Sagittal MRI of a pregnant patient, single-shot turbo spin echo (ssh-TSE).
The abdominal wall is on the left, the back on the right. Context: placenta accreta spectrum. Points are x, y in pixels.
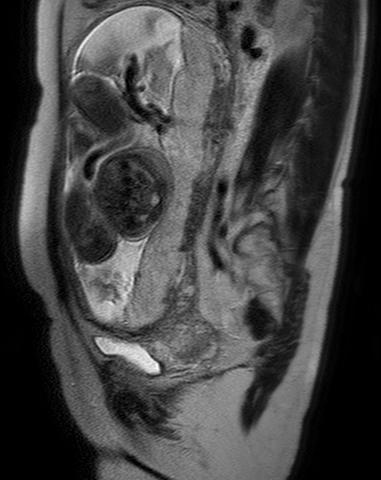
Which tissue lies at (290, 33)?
Maternal kidney.
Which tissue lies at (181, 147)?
Placenta.
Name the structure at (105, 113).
Fetal limb.
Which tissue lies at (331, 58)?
Paraspinal muscle.
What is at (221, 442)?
Subcutaneous fat.